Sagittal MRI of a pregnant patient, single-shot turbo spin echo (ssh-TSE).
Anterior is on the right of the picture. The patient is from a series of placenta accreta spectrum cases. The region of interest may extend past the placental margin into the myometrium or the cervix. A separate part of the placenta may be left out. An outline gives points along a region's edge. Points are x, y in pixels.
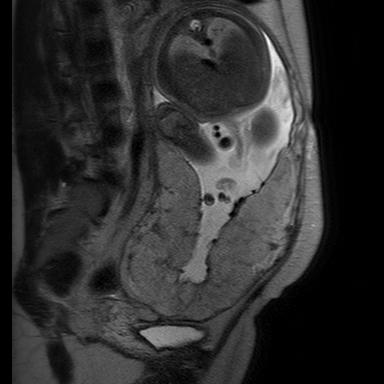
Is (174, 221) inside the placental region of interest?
Yes, it lies within the region.
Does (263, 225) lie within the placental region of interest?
Yes, it is inside.
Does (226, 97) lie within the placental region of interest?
No, it lies outside the region.
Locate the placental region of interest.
Placental region of interest: outline (154, 138) (154, 194) (120, 261) (120, 287) (130, 298) (101, 304) (100, 320) (113, 328) (143, 321) (200, 324) (229, 307) (282, 254) (298, 213) (300, 175) (297, 156) (289, 147) (213, 246) (210, 275) (201, 285) (179, 285) (175, 277) (196, 238) (198, 180) (182, 156).